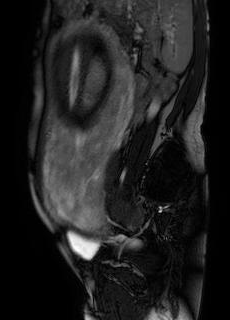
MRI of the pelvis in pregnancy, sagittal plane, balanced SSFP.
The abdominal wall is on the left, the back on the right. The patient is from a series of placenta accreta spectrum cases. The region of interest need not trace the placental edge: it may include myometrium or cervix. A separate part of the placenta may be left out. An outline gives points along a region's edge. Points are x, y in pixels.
Position of the placenta accreta region of interest: outline 109,29 125,46 132,70 134,98 131,120 123,139 105,159 103,194 106,234 85,235 65,225 43,207 45,141 51,116 57,118 82,158 87,135 102,120 118,89 117,67 110,45.
The region takes up about 11% of the picture's area.